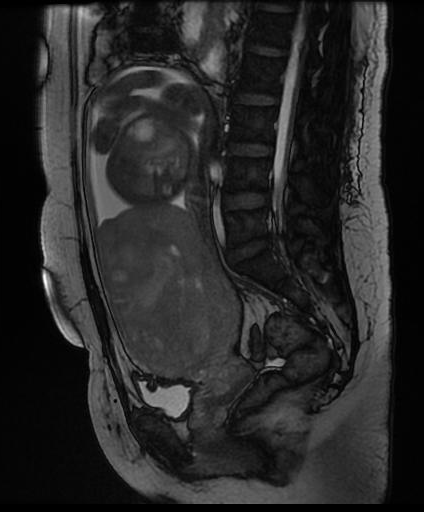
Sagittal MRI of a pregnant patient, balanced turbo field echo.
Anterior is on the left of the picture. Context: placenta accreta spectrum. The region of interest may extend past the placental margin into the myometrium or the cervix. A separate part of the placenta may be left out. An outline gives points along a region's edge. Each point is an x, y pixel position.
The region of interest for placenta accreta spans about 35% of the picture's height.
Position of the region of interest for placenta accreta: outline (148, 206) (205, 214) (242, 310) (236, 349) (186, 381) (144, 372) (131, 359) (96, 264) (91, 230).